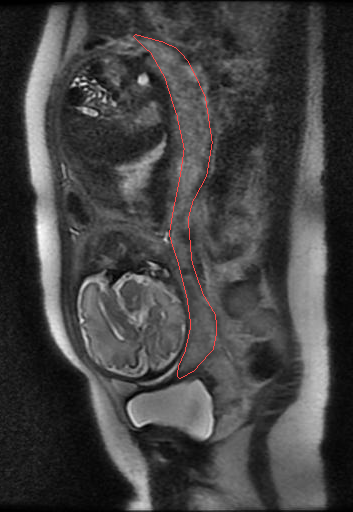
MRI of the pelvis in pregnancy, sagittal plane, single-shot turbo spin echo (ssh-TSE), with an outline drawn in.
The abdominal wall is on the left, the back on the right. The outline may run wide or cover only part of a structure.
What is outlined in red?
The placental region of interest. From top to bottom the region covers roughly 65% of the picture. At its thickest the region measures about 10% of its long extent.